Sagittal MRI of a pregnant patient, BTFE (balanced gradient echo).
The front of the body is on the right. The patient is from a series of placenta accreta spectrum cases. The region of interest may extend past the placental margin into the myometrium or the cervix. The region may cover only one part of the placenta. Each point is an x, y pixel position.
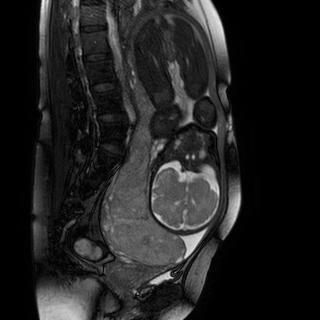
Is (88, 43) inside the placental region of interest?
No, it lies outside the region.
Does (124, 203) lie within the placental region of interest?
Yes, it lies within the region.